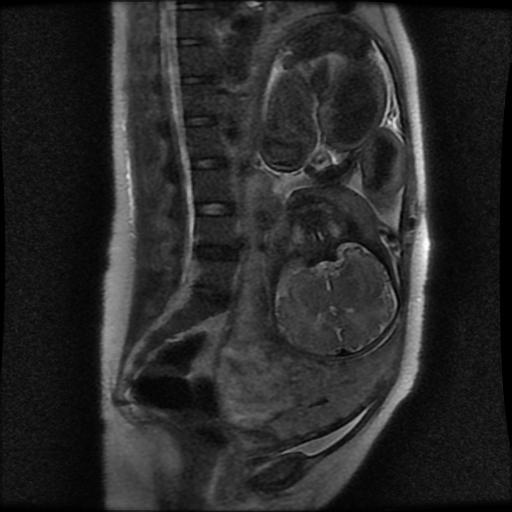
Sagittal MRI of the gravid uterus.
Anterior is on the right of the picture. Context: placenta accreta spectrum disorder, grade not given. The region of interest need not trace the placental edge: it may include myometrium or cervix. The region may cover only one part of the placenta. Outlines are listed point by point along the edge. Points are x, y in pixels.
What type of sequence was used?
Single-shot turbo spin echo (ssh-TSE).
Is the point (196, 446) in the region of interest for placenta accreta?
No.
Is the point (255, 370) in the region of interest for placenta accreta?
Yes, it is inside.
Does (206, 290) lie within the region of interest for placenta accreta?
No, it lies outside the region.
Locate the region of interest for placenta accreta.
Region of interest for placenta accreta: outline 257,168 243,180 243,249 219,370 226,423 239,449 295,446 359,412 388,376 400,326 399,317 381,344 332,363 292,357 270,336 268,269 277,201.